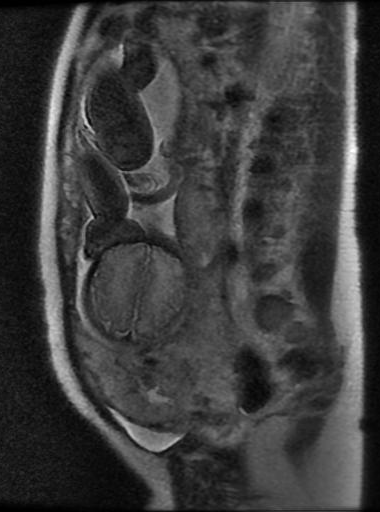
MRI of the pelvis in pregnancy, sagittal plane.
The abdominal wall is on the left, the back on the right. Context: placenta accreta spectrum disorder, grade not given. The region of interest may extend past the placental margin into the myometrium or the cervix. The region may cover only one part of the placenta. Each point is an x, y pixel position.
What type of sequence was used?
Single-shot turbo spin echo.
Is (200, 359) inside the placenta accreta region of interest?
Yes, it lies within the region.